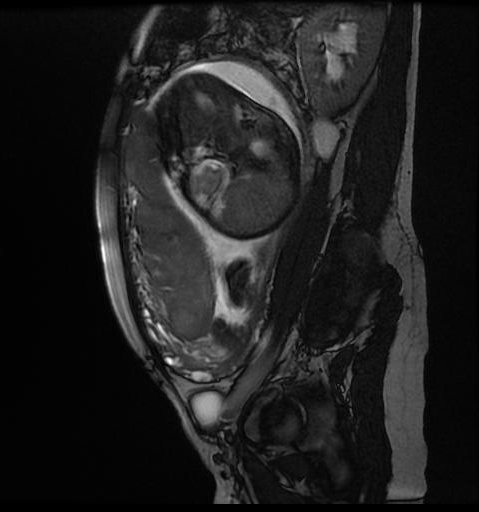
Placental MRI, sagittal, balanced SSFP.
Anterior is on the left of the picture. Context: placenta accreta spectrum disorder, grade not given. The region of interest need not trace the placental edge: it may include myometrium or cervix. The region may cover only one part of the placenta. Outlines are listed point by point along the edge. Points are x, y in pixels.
The placenta accreta region of interest takes up about 6% of the picture's area. From top to bottom the region covers roughly 55% of the picture.
Position of the placenta accreta region of interest: outline 140,110 150,111 159,170 168,196 206,254 211,303 207,336 230,352 254,344 247,358 219,380 192,380 172,369 159,359 145,330 128,250 122,166 122,146 131,118.